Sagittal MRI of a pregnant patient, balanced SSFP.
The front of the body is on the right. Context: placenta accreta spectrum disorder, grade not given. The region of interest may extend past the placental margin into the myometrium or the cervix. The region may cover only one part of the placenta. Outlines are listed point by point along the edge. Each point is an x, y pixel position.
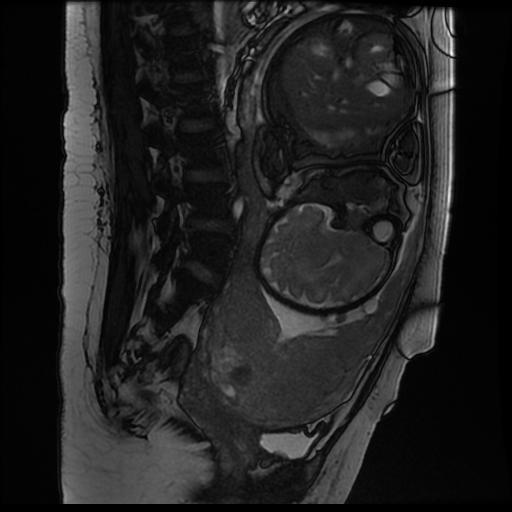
Placenta accreta region of interest: outline 243,134 237,151 245,206 240,243 223,289 204,314 179,398 204,427 253,434 305,424 350,397 391,326 423,238 420,223 378,313 332,339 300,335 277,344 276,322 251,267 264,214.
Measurements: From top to bottom the region covers roughly 60% of the picture.